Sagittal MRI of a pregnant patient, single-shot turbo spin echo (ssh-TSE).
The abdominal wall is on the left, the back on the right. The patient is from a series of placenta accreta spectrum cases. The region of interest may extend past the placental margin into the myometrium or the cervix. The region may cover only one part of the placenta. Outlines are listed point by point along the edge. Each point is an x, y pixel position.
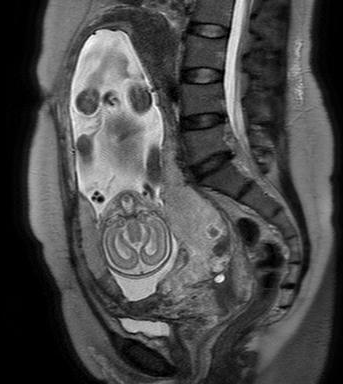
- The region of interest for placenta accreta takes up about 10% of the picture's area.
Position of the region of interest for placenta accreta: outline (170, 130) (193, 181) (219, 205) (240, 238) (250, 263) (252, 288) (246, 303) (233, 312) (176, 319) (115, 316) (92, 291) (74, 248) (76, 193) (94, 211) (92, 224) (102, 263) (125, 301) (154, 294) (178, 261) (177, 239) (161, 196) (164, 136).